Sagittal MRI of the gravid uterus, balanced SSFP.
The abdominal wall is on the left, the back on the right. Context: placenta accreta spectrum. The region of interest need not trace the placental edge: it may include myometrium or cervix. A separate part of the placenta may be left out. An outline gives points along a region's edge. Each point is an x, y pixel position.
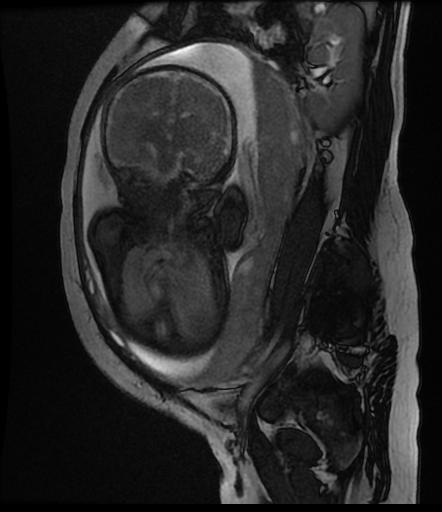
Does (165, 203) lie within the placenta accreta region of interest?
No, it is outside.
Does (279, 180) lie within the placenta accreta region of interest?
Yes.
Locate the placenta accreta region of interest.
Placenta accreta region of interest: outline (255, 58) (273, 66) (289, 86) (304, 117) (304, 153) (266, 284) (255, 351) (245, 373) (232, 387) (197, 389) (187, 386) (209, 364) (226, 330) (238, 259) (266, 234) (268, 209) (259, 179) (261, 136) (252, 73).